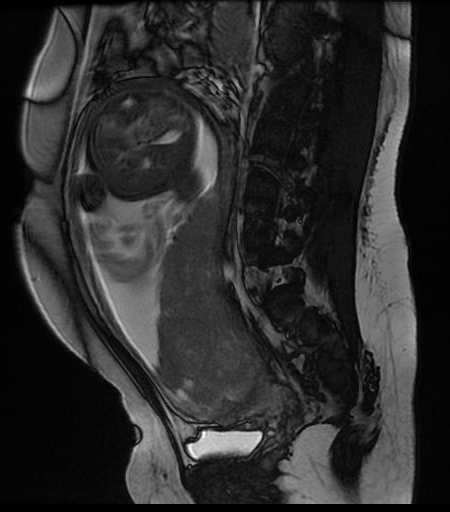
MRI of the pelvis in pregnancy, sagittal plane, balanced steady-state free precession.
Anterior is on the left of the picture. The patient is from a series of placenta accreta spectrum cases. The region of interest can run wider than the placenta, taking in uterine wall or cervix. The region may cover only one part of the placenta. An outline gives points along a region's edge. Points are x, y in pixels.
- From top to bottom the region of interest for placenta accreta covers roughly 45% of the picture.
Region of interest for placenta accreta: outline (229, 182) (234, 191) (222, 244) (221, 278) (270, 373) (256, 403) (241, 417) (232, 422) (185, 421) (161, 395) (159, 314) (166, 255) (204, 194).